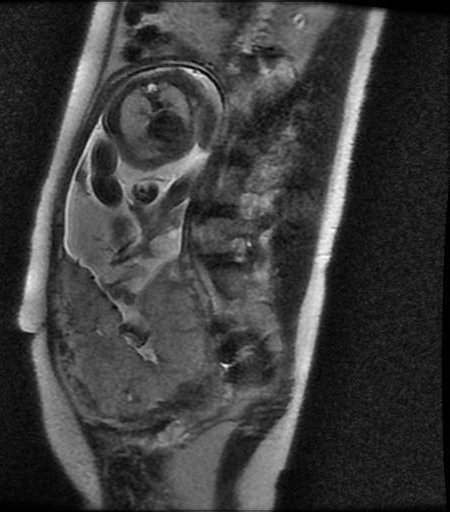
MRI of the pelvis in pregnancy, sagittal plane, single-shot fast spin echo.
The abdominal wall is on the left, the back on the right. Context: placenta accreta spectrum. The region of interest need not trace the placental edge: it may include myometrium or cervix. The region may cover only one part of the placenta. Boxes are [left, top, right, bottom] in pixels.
Placenta accreta region of interest: box [50, 252, 224, 421].
From top to bottom the region covers roughly 35% of the picture.